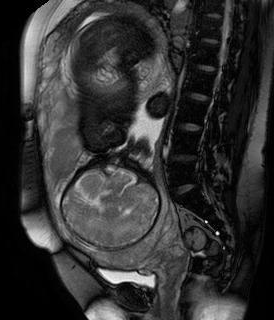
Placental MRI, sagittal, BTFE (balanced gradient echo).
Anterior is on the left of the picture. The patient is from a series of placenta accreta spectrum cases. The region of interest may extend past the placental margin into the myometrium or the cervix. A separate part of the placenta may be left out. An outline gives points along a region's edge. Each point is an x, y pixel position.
The placenta accreta region of interest spans about 55% of the picture's height.
Placenta accreta region of interest: outline 66,100 74,105 75,127 83,149 72,171 54,188 53,201 63,227 77,242 94,252 108,254 124,251 142,242 155,227 161,214 162,193 154,158 160,140 160,157 167,193 180,222 182,242 190,251 184,265 162,274 145,268 121,269 104,266 74,245 57,227 46,191 44,134 51,116.